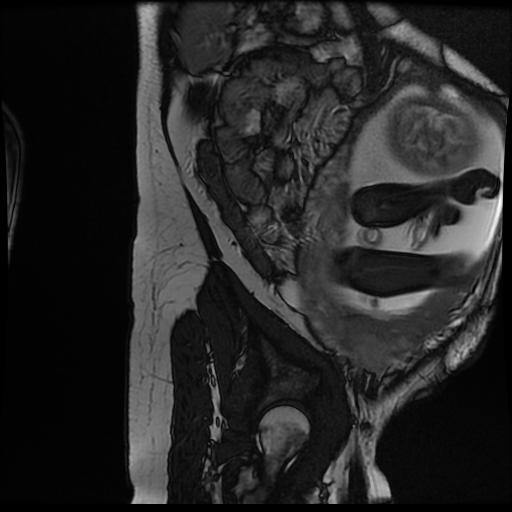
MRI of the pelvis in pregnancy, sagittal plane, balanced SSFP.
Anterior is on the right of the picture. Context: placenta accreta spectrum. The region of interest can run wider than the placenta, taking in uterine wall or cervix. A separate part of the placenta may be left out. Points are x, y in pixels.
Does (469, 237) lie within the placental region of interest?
No.
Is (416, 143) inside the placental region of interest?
No, it lies outside the region.
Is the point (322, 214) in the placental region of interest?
Yes.